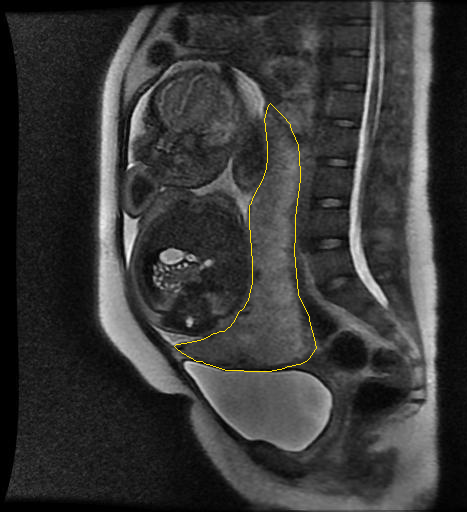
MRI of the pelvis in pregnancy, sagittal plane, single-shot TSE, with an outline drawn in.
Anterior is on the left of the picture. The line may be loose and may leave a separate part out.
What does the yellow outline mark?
The region of interest for placenta accreta. It is at most about 25% as thick as it is long.